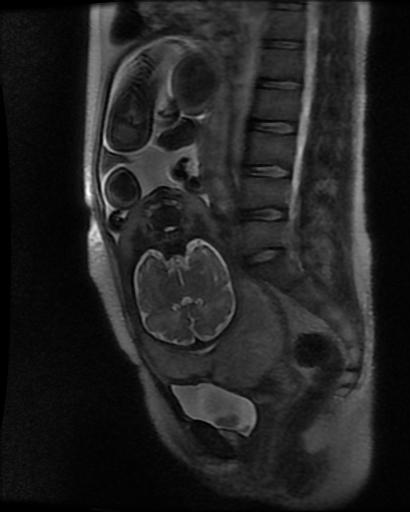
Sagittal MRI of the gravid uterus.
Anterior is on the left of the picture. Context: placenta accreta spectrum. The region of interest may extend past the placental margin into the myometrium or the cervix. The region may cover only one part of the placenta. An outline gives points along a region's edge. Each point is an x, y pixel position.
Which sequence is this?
Single-shot fast spin echo.
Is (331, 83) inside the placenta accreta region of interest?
No, it lies outside the region.
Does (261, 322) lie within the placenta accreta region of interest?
Yes.
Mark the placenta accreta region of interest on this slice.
Placenta accreta region of interest: outline 226,83 231,88 230,170 238,207 238,265 272,296 285,318 287,362 298,372 301,387 287,405 258,402 240,389 203,375 171,378 151,364 140,342 140,336 165,350 202,354 229,334 240,314 230,241 211,202 203,172 206,127.